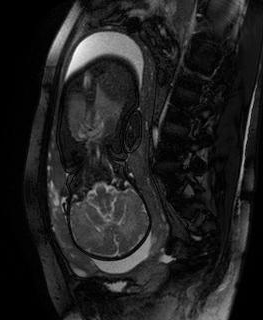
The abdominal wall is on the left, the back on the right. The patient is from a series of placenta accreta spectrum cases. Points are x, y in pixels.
Sagittal MRI of the gravid uterus, BTFE (balanced gradient echo).
Amniotic fluid: (94, 45).
Fetal trunk: (115, 81).
Fetal brain: (84, 219) and (128, 239).
Placenta: (159, 220).
Rectum or sigmoid colon: (178, 290).